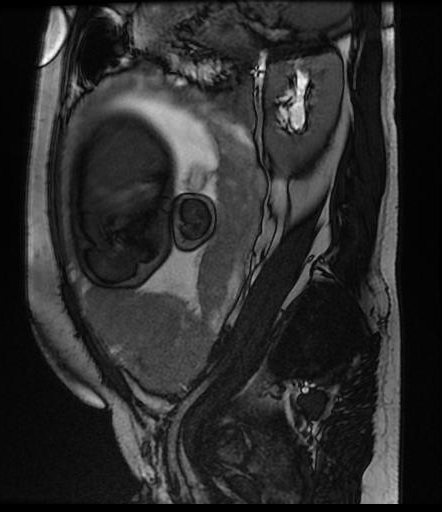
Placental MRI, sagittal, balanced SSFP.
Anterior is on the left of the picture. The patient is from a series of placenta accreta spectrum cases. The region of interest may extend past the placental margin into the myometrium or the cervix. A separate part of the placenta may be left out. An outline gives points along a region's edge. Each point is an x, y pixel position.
The placenta accreta region of interest takes up about 8% of the picture's area.
Position of the placenta accreta region of interest: outline 205,113 243,128 253,144 263,170 263,212 245,283 203,372 188,389 148,393 104,341 88,308 90,290 182,297 201,314 198,263 217,215 218,150.